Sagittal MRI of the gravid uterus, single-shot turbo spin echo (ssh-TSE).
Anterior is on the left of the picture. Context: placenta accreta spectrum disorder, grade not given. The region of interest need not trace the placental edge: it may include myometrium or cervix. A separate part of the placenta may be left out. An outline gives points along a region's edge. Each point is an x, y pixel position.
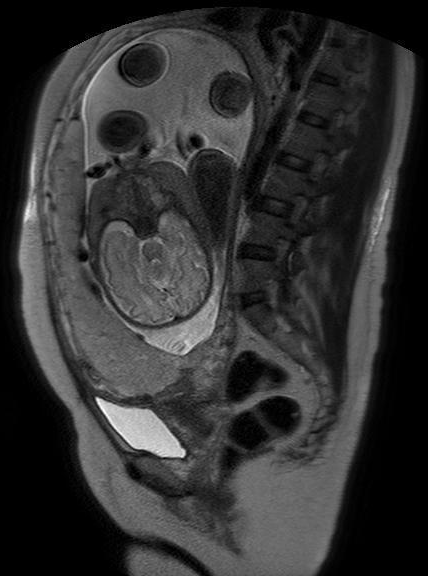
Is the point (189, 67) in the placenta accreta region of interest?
No, it is outside.
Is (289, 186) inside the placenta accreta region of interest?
No.
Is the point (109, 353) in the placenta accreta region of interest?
Yes, it is inside.
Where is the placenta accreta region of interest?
Placenta accreta region of interest: outline (69, 104) (76, 104) (81, 128) (78, 252) (108, 314) (134, 338) (177, 355) (198, 349) (227, 315) (223, 372) (211, 395) (220, 431) (203, 451) (182, 443) (151, 406) (122, 402) (95, 386) (67, 340) (43, 229) (41, 177) (48, 140).